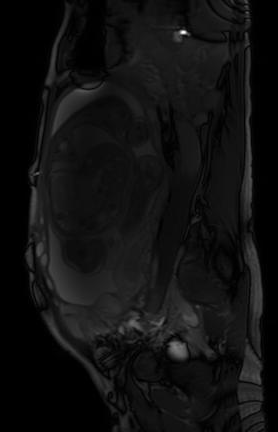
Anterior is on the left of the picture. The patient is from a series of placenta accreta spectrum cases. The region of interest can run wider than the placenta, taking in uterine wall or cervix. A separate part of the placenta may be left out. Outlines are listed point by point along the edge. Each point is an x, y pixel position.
Placental MRI, sagittal, balanced turbo field echo, slices from one side toward the other.
Image 1: placenta accreta region of interest, outline 157,215 151,240 144,303 129,309 104,333 80,339 57,316 53,307 54,295 66,302 83,306 92,305 98,296 113,295 118,287 113,274 128,243 150,218.
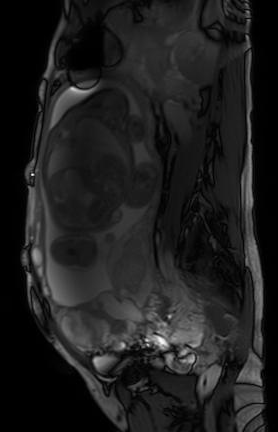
Image 2: region of interest, outline 152,217 165,322 155,334 119,348 82,351 58,330 53,302 73,307 112,290 113,247 125,231.
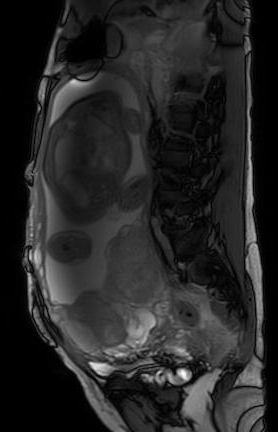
Image 3: region of interest, outline 146,207 170,289 172,317 179,327 195,330 206,348 191,355 156,349 129,363 91,359 68,342 50,305 71,306 85,292 102,288 109,245.
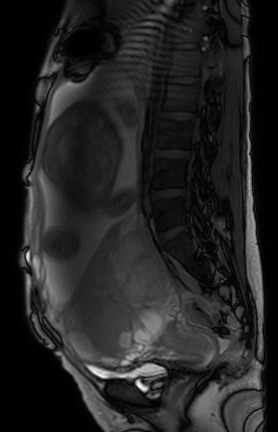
Image 4: region of interest, outline 138,208 178,292 186,325 213,339 197,362 153,359 122,370 92,364 68,349 47,315 49,300 58,311 68,306 106,231.
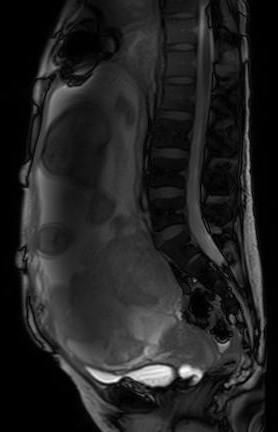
Image 5: region of interest, outline 133,214 143,217 151,243 179,287 180,317 214,343 216,353 200,374 182,377 170,364 146,364 121,374 86,365 66,352 35,315 31,296 66,286 71,275 86,272 81,257 91,232 106,246 114,238 113,219.
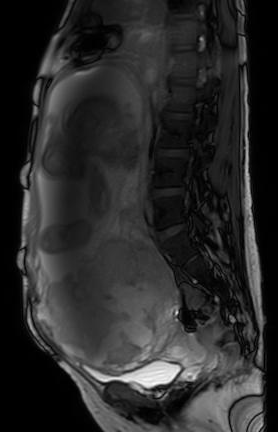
Image 6: region of interest, outline 137,204 171,269 179,295 174,320 186,335 194,335 201,351 198,361 154,359 110,374 52,346 34,305 49,284 61,283 69,274 78,285 82,266 98,256 103,240 118,232 120,210.
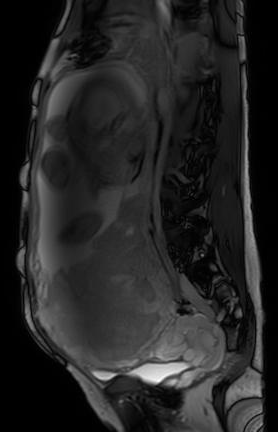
Image 7: region of interest, outline 150,190 149,231 169,277 175,312 178,317 202,315 219,328 222,354 210,367 196,368 181,359 147,360 122,371 88,368 41,329 34,295 45,298 59,271 64,274 91,257 96,238 116,220 124,198.
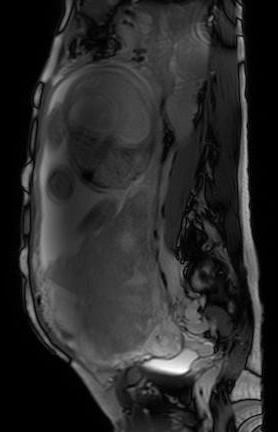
Image 8: region of interest, outline 157,179 157,260 171,319 183,333 182,347 170,358 152,357 125,369 84,366 47,327 36,261 47,268 60,256 74,256 86,237 97,236 117,215 135,185.
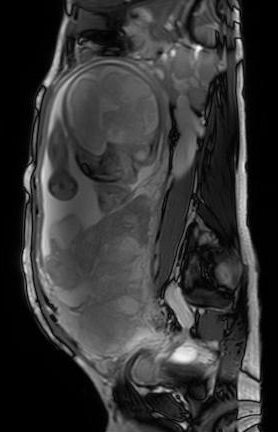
Image 9: region of interest, outline 152,177 164,179 153,256 164,342 160,348 123,353 107,373 99,373 51,318 36,256 50,251 54,224 73,215 85,230.
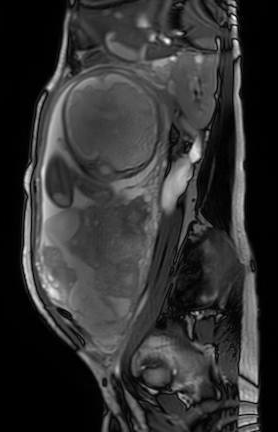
Image 10: region of interest, outline 135,185 159,191 159,225 134,316 123,342 108,351 64,308 49,301 38,277 37,250 45,238 45,222 54,214 72,207 104,207.
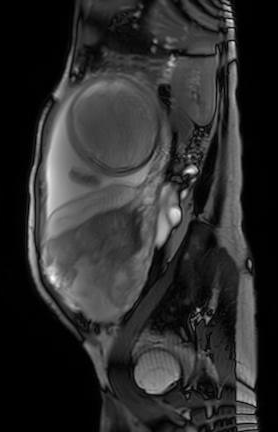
Image 11: region of interest, outline 117,185 156,187 156,224 137,298 115,320 102,320 73,310 49,284 40,266 38,234 56,210.
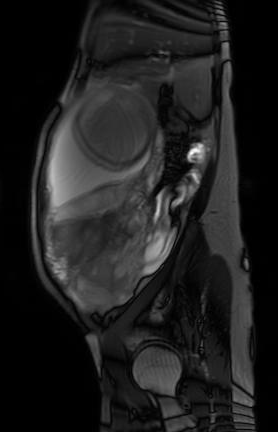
Image 12: region of interest, outline 119,183 136,185 149,203 140,270 128,299 102,314 89,313 79,309 51,272 44,224 69,198.